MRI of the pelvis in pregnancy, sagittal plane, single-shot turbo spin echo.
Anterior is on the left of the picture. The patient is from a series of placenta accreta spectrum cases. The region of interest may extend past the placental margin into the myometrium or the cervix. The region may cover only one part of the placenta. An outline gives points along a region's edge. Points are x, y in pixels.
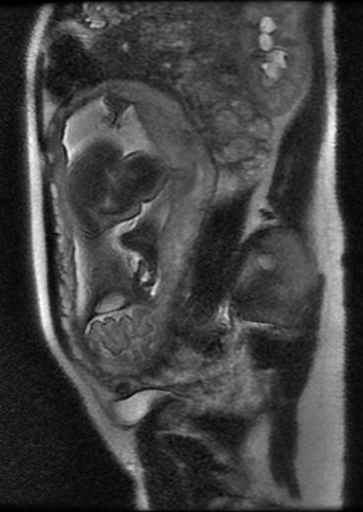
{"placenta accreta region of interest": "outline 118,79 158,87 180,105 199,134 216,172 177,295 167,341 160,326 156,300 163,276 161,244 176,202 176,176 168,157 149,138 136,103 112,94 111,85"}
The region spans about 50% of the picture's height. It is at most about 15% as thick as it is long.